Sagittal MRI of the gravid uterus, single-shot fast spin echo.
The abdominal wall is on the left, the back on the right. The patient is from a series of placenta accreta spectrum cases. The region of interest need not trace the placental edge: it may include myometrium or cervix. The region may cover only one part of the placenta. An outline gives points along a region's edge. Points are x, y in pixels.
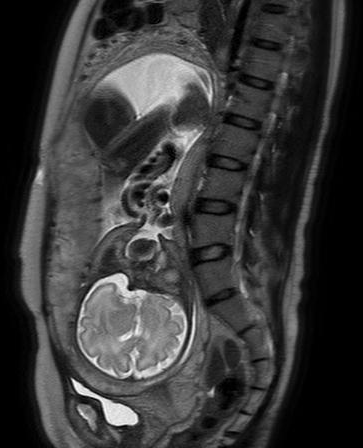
The placental region of interest takes up about 7% of the picture's area. It spans about 70% of the picture's height.
Placental region of interest: outline 80,103 79,127 95,160 98,194 89,251 75,279 71,327 78,353 98,378 118,383 189,376 197,389 180,422 164,424 141,407 100,391 78,375 64,355 46,279 53,152 73,122.